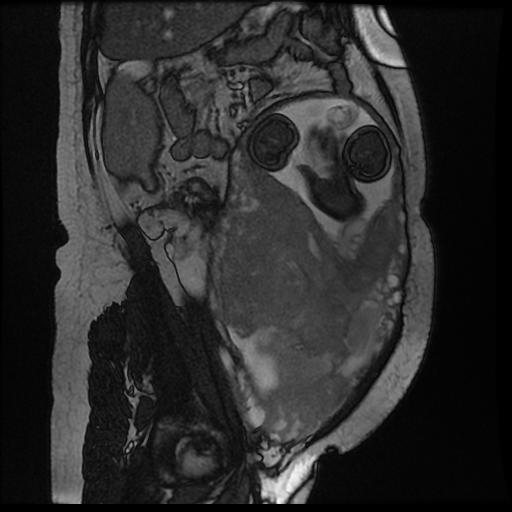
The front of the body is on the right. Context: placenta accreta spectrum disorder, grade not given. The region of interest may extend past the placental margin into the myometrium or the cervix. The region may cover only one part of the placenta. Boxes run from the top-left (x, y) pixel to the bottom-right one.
Sagittal MRI of the gravid uterus, two sequences at about the same level.
Image 1, BTFE (balanced gradient echo): region of interest for placenta accreta, box (210, 146) to (408, 443).
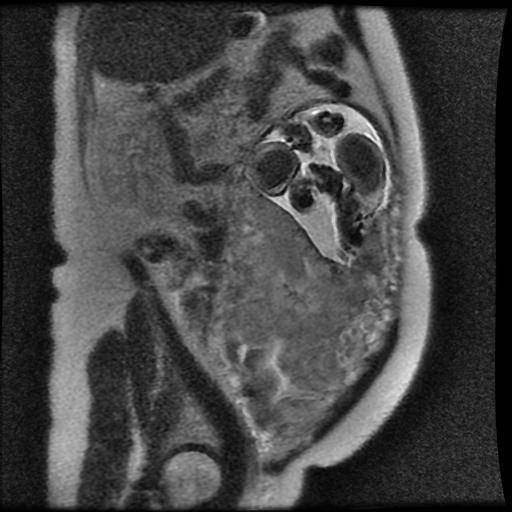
Image 2, single-shot turbo spin echo: region of interest, box (210, 179) to (398, 444).